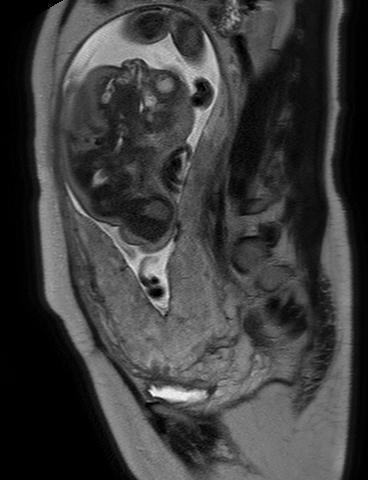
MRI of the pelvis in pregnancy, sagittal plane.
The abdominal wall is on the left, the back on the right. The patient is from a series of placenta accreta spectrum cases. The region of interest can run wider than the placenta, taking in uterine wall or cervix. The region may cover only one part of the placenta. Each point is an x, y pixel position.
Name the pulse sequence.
Single-shot turbo spin echo.
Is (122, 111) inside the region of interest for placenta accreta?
No, it lies outside the region.
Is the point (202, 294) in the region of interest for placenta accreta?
Yes.
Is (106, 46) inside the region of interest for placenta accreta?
No.